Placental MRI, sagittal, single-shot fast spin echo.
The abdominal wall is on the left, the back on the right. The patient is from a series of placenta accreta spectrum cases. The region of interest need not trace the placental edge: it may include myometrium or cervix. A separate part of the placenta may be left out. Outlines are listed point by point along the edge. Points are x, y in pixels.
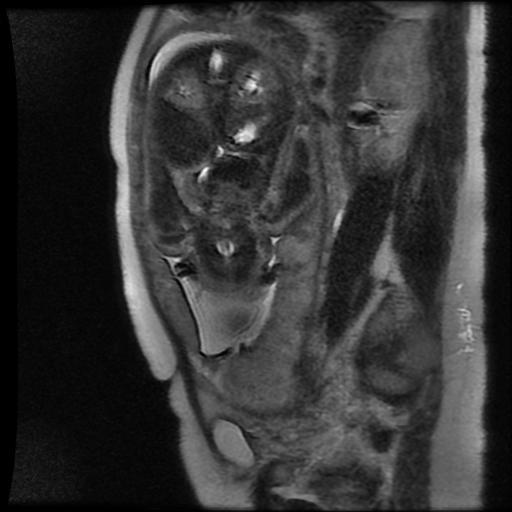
Placenta accreta region of interest: outline 323,191 317,298 296,400 291,408 268,415 238,409 213,393 167,327 144,248 156,252 169,268 198,332 201,352 211,360 224,359 255,344 264,332 280,284 277,245.
The region fills about 5% of the picture. It spans about 45% of the picture's height.